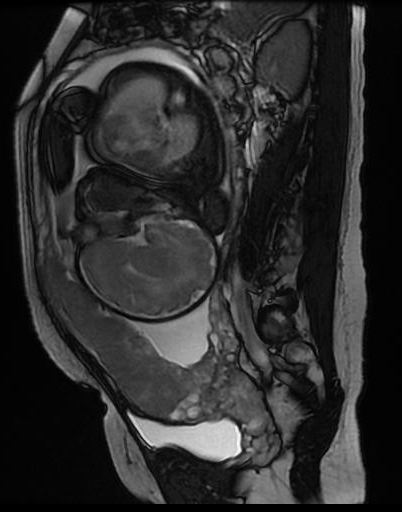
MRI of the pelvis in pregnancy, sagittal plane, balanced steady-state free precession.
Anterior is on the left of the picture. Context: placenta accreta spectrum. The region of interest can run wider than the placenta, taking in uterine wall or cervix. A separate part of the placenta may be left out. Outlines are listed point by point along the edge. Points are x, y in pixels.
{"region of interest for placenta accreta": "outline 53,254 63,274 106,315 143,334 160,359 187,370 211,349 210,309 219,287 237,333 236,362 259,384 270,416 265,431 229,416 179,424 133,410 59,316 48,290"}
The region takes up about 7% of the picture's area.